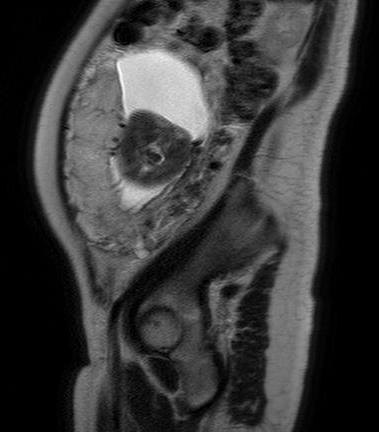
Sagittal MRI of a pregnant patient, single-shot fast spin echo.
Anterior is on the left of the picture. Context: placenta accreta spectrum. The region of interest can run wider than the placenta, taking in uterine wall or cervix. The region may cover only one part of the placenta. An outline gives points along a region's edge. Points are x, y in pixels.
The placental region of interest takes up about 6% of the picture's area.
{"placental region of interest": "outline 112,60 119,93 110,150 113,198 128,215 158,197 146,216 149,244 126,254 96,246 76,224 62,169 73,94 86,69"}